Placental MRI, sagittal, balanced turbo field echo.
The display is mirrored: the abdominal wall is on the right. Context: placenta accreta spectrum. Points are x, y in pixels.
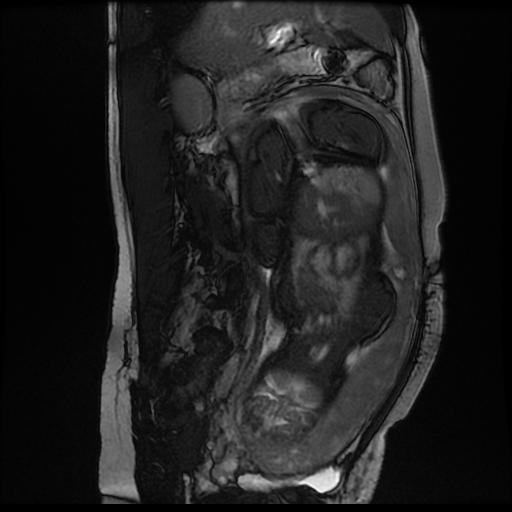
Maternal liver: (234, 30).
Maternal bowel: (231, 113).
Placenta: (405, 234).
Fetal trunk: (307, 287).
Subcutaneous fat: (120, 464).